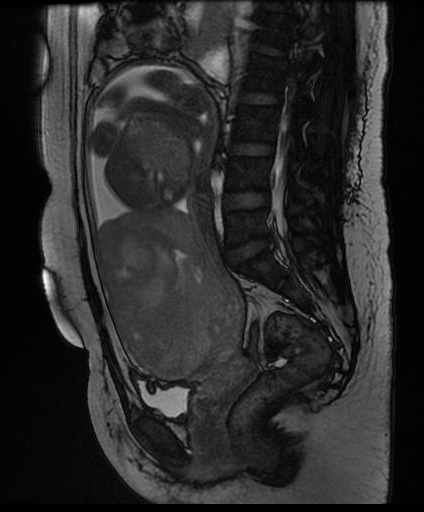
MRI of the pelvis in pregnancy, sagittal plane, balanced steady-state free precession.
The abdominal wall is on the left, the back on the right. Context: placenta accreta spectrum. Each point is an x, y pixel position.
Subcutaneous fat: (59, 100) and (347, 435).
Fetal limb: (193, 102).
Maternal vertebral body: (267, 116).
Myometrium: (202, 208).
Placenta: (170, 338).